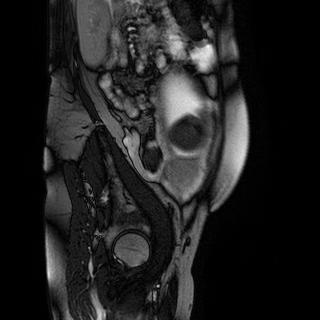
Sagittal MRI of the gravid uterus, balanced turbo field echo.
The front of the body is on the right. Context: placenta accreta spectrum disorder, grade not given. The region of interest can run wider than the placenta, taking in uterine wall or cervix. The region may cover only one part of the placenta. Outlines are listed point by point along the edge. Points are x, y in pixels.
Position of the region of interest for placenta accreta: outline (200, 158) (171, 158) (162, 173) (165, 189) (182, 202) (196, 192) (205, 176) (206, 165).
- At its thickest the region measures about 80% of its long extent.